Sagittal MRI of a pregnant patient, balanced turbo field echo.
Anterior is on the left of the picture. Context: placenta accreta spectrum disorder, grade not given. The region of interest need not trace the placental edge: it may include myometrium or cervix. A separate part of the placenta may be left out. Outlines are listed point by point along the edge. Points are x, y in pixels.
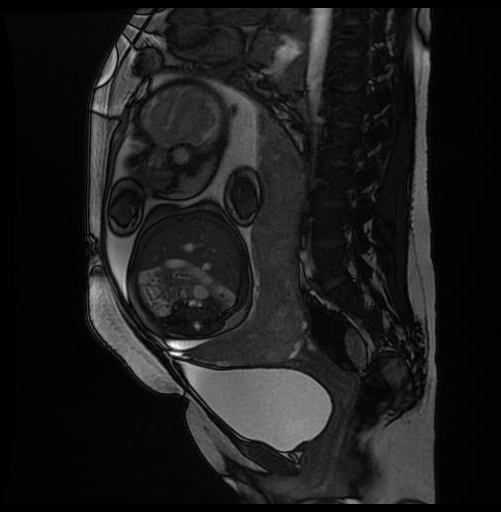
Region of interest for placenta accreta: outline 262,109 290,138 301,170 303,193 296,228 299,301 314,343 353,377 351,395 341,402 304,371 216,367 187,360 183,352 237,329 255,312 260,298 251,233 263,203 264,180 258,163.
The region spans about 55% of the picture's height.